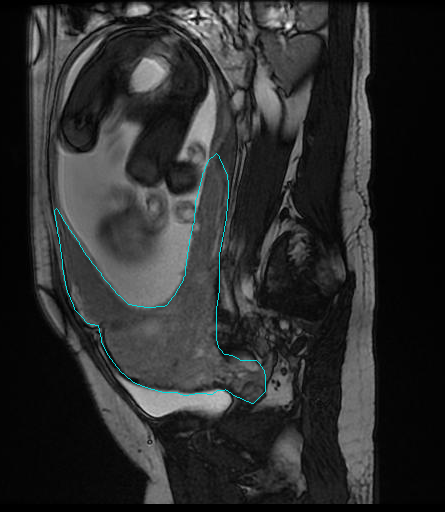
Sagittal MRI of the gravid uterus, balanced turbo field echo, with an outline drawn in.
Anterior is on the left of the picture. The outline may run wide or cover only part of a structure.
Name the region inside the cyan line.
The placenta accreta region of interest. It takes up about 8% of the picture's area. It spans about 50% of the picture's height.